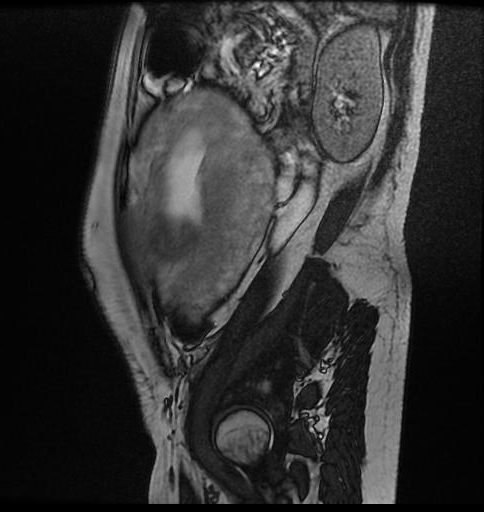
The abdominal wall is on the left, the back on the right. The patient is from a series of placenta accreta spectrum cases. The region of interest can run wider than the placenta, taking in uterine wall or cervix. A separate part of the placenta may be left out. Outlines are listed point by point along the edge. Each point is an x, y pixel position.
Sagittal MRI of the gravid uterus, balanced turbo field echo, slices from one side toward the other.
Image 1: region of interest for placenta accreta, outline 259,143 274,164 272,212 262,238 234,289 209,316 178,313 167,305 167,289 195,251 209,160 232,145.
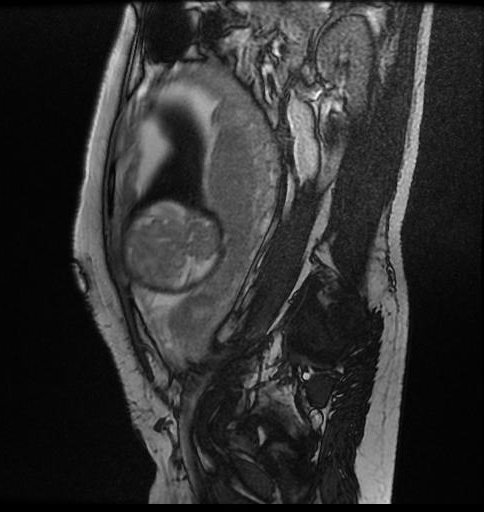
Image 2: region of interest, outline 256,109 279,146 272,219 207,349 198,362 185,357 181,369 158,350 145,318 151,311 172,310 180,298 200,290 223,259 225,230 210,189 209,161 223,124.
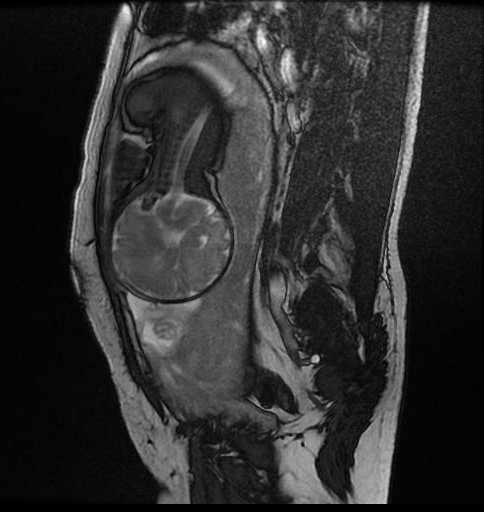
Image 3: region of interest, outline 236,108 263,109 272,135 273,175 251,282 244,394 260,407 259,421 224,420 216,413 179,416 153,389 144,344 157,356 170,355 231,267 238,223 219,181.
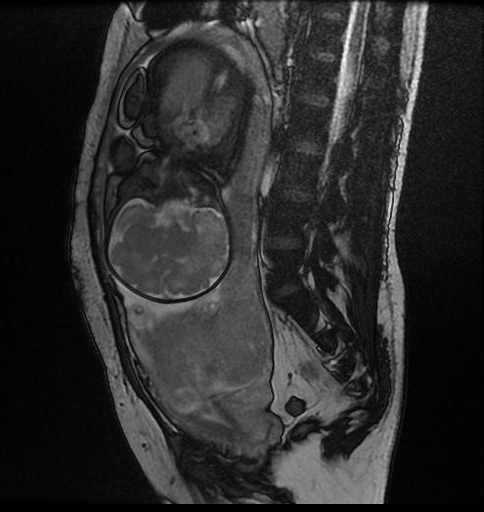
Image 4: region of interest, outline 261,108 265,110 265,159 255,190 256,258 261,299 272,331 268,406 279,420 280,436 267,449 242,453 218,448 176,426 153,399 136,368 135,361 139,362 126,321 139,329 154,329 214,292 232,269 235,238 227,196 243,155 248,126 255,110.
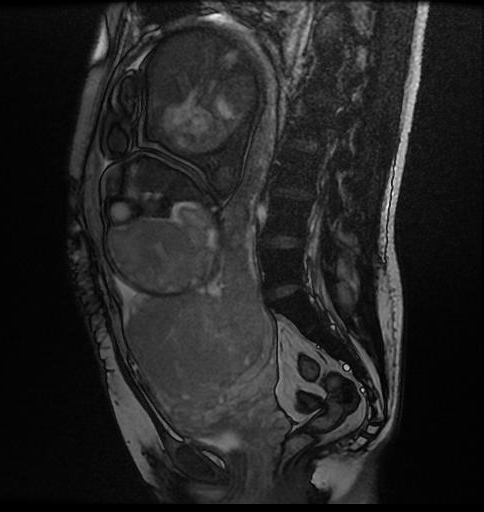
Image 5: region of interest, outline 243,204 255,206 257,274 276,332 272,390 286,416 285,428 266,442 232,428 200,437 179,430 138,382 125,338 144,300 184,292 223,295 224,220 231,206.
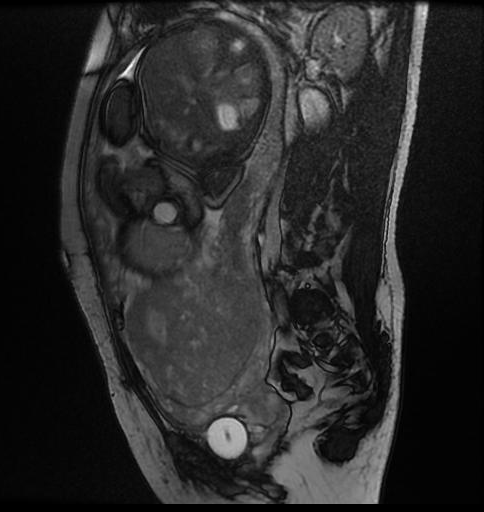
Image 6: region of interest, outline 262,167 270,188 255,241 274,319 265,374 288,404 284,431 273,437 229,413 196,432 175,428 141,378 125,341 123,311 130,294 205,262 236,188.
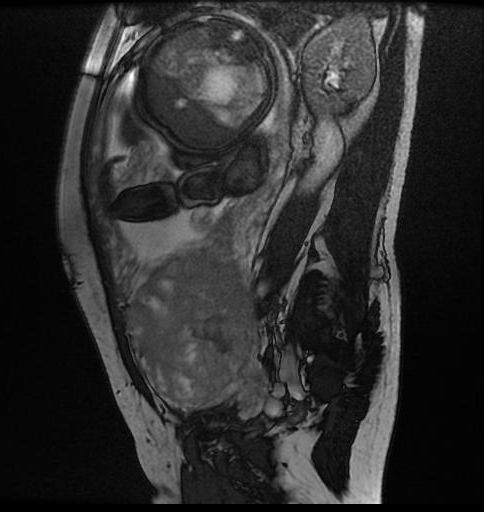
Image 7: region of interest, outline 246,203 271,206 248,292 265,393 252,415 241,416 233,399 210,409 180,408 163,399 142,371 120,306 143,259 199,247 230,207.
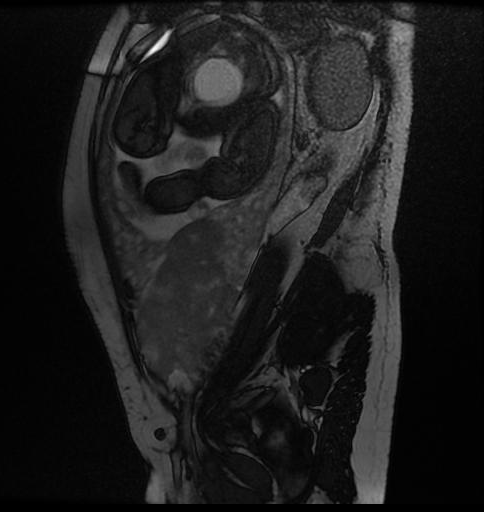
Image 8: region of interest, outline 229,216 264,216 258,250 195,387 175,392 144,366 130,310 150,256 168,237 199,219.